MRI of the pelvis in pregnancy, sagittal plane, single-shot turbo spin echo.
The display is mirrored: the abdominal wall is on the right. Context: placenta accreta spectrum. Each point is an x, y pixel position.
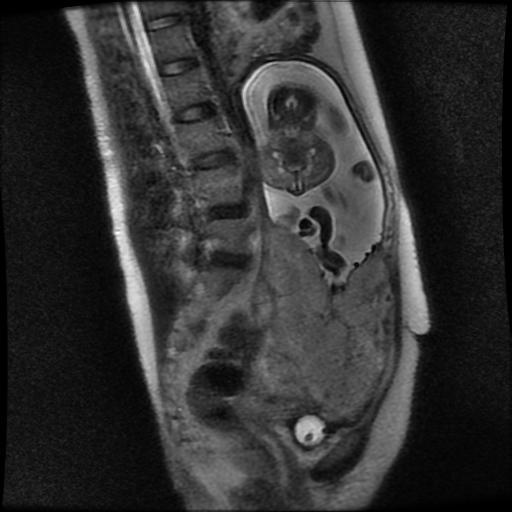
Position of the amniotic fluid: (255, 90) and (346, 153).
Position of the maternal vertebral body: (201, 190).
Position of the rectum or sigmoid colon: (237, 338).